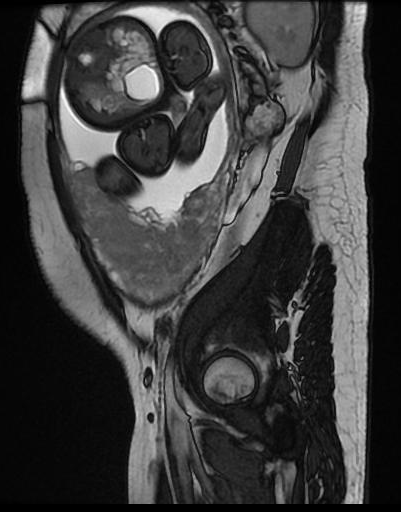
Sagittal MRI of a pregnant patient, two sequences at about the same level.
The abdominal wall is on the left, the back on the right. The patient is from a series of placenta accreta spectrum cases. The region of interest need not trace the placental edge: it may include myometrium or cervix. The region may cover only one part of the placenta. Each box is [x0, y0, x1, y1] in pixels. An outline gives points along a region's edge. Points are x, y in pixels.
Image 1, BTFE (balanced gradient echo): placenta accreta region of interest, outline 227,158 228,183 221,217 191,275 176,292 153,303 139,304 120,292 98,263 74,203 71,179 89,166 95,183 107,196 122,200 142,222 161,226 178,219 186,198 198,185 212,180.
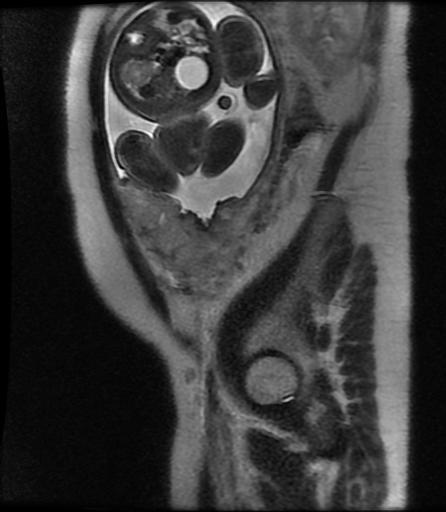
Image 2, single-shot fast spin echo: region of interest, box [119, 184, 258, 285].